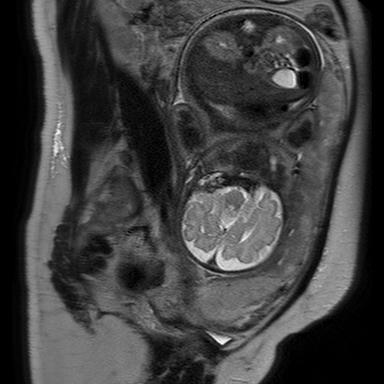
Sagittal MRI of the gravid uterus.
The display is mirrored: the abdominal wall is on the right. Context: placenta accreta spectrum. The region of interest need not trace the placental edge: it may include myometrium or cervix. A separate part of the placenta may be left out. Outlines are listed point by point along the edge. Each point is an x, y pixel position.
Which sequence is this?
Single-shot fast spin echo.
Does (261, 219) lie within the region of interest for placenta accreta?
No, it lies outside the region.
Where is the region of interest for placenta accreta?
Region of interest for placenta accreta: outline (320, 38) (324, 73) (318, 104) (323, 124) (303, 156) (296, 218) (283, 262) (263, 275) (210, 280) (187, 259) (184, 276) (201, 324) (232, 332) (249, 330) (281, 302) (315, 248) (347, 107) (335, 54).